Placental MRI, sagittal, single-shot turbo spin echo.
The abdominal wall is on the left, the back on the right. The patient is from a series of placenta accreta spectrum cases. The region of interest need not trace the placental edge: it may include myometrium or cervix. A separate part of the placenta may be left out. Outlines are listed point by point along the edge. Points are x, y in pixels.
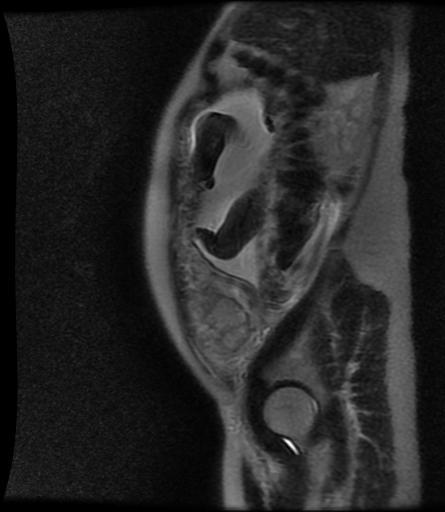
Region of interest for placenta accreta: outline 185,157 194,192 189,230 198,250 242,278 266,309 280,311 236,367 218,367 186,324 174,258 174,193.
The region spans about 40% of the picture's height. It is at most about 35% as thick as it is long.